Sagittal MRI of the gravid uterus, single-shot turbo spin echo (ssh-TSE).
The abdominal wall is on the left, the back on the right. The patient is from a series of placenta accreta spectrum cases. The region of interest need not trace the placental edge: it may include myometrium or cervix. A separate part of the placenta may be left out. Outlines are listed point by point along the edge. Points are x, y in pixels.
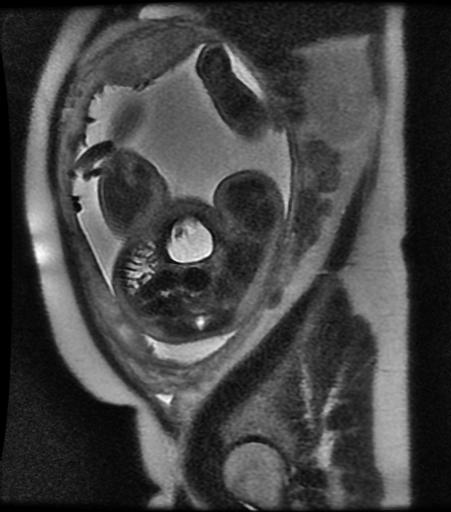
Position of the placenta accreta region of interest: outline (155, 23) (192, 23) (208, 27) (218, 34) (219, 40) (202, 42) (184, 50) (140, 82) (103, 83) (89, 97) (67, 151) (68, 188) (76, 231) (111, 300) (151, 355) (151, 362) (129, 355) (105, 335) (81, 293) (57, 210) (54, 140) (65, 93) (81, 66) (116, 41).
- The region is at most about 15% as thick as it is long.
- It spans about 65% of the picture's height.